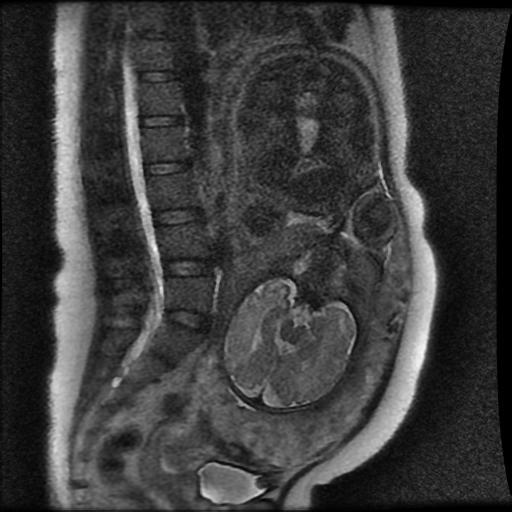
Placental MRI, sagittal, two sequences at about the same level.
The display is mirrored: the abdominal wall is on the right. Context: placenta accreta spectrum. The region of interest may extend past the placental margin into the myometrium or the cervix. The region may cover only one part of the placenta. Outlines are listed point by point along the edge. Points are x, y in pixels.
Image 1, single-shot fast spin echo: region of interest for placenta accreta, outline (397, 225) (363, 355) (335, 401) (296, 415) (253, 414) (227, 389) (209, 348) (193, 364) (185, 408) (161, 438) (167, 466) (209, 457) (264, 468) (293, 464) (344, 434) (379, 386) (404, 316) (408, 269).
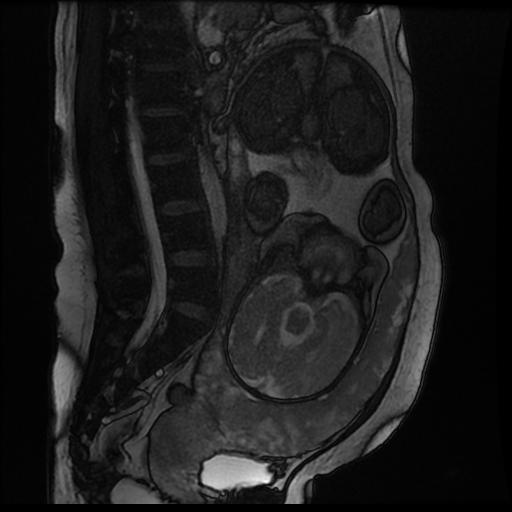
Image 2, balanced turbo field echo: region of interest, outline (230, 209) (223, 303) (203, 353) (196, 389) (160, 418) (154, 432) (154, 463) (165, 469) (181, 471) (197, 466) (217, 451) (267, 459) (299, 454) (323, 444) (387, 376) (410, 305) (415, 244) (408, 231) (386, 276) (379, 314) (343, 381) (320, 399) (305, 404) (254, 401) (231, 385) (221, 364) (221, 324) (239, 277) (242, 254) (240, 226).